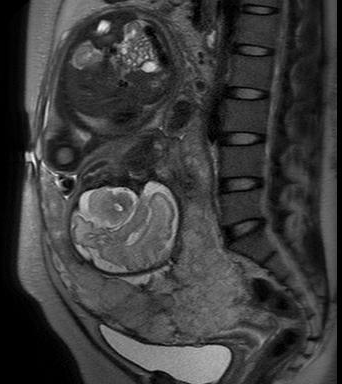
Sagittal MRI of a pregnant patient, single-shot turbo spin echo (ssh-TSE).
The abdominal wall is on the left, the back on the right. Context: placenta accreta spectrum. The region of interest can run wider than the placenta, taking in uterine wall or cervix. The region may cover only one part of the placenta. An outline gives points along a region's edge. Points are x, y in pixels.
Measurements: From top to bottom the region of interest for placenta accreta covers roughly 65% of the picture.
Region of interest for placenta accreta: outline (200, 105) (222, 248) (242, 272) (252, 301) (276, 319) (258, 347) (249, 351) (238, 352) (216, 341) (197, 346) (150, 343) (103, 324) (72, 298) (45, 243) (39, 170) (60, 198) (62, 239) (78, 261) (107, 278) (142, 288) (164, 280) (182, 250) (192, 197) (182, 145).